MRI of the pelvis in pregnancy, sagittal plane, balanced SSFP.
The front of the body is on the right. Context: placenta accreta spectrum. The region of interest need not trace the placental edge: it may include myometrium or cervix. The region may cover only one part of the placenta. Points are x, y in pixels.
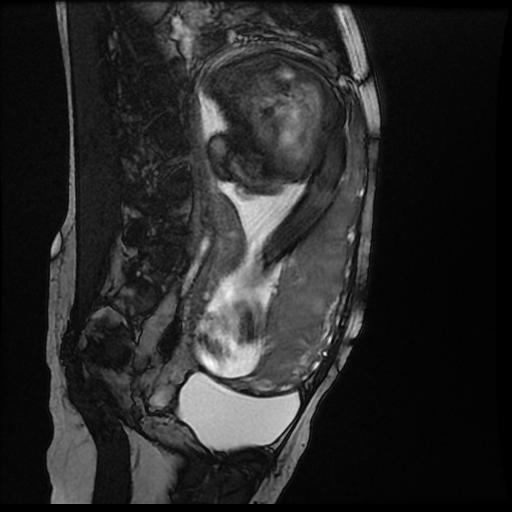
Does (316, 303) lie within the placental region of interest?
Yes, it lies within the region.
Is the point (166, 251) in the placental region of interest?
No, it is outside.